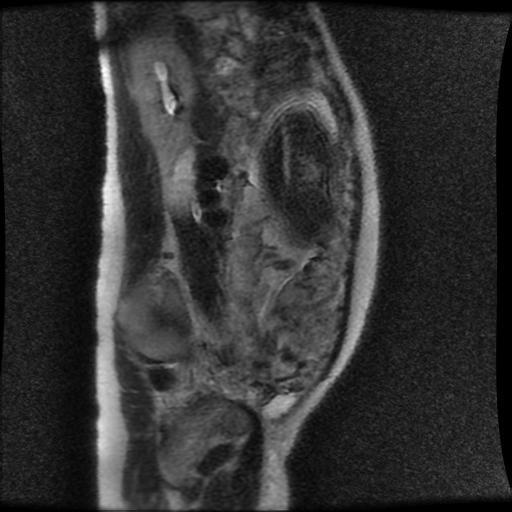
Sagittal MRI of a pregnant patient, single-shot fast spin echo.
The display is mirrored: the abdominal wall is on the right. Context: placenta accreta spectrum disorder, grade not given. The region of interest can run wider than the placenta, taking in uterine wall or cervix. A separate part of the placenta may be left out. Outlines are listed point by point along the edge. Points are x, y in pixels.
The region of interest for placenta accreta spans about 40% of the picture's height.
Region of interest for placenta accreta: outline 245,188 232,227 222,317 200,343 195,362 215,387 261,399 277,388 307,386 329,361 340,329 349,229 341,202 330,243 294,272 261,331 258,195.